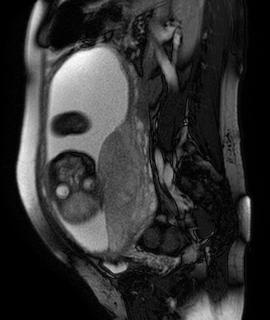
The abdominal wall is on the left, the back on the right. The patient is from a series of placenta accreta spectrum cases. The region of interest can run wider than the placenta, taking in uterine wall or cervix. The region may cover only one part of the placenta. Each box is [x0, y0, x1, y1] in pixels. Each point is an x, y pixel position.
MRI of the pelvis in pregnancy, sagittal plane, balanced SSFP.
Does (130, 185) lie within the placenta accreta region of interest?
Yes, it lies within the region.
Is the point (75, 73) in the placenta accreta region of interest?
No.
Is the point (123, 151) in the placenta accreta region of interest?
Yes, it is inside.
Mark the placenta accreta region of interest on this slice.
Placenta accreta region of interest: box [100, 126, 159, 259].